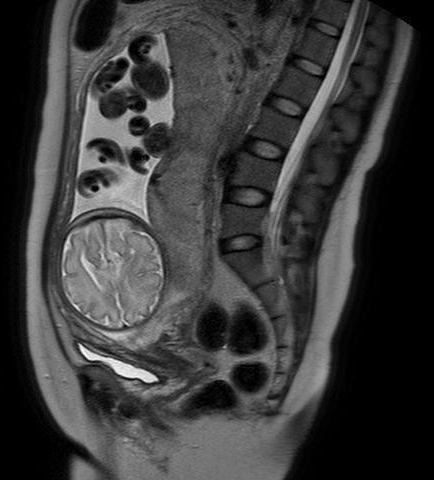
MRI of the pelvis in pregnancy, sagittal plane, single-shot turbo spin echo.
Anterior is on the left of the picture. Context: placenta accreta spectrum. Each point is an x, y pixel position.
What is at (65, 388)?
Subcutaneous fat.
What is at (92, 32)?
Maternal bowel.
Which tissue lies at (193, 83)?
Placenta.
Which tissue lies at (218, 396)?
Rectum or sigmoid colon.
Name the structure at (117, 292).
Fetal brain.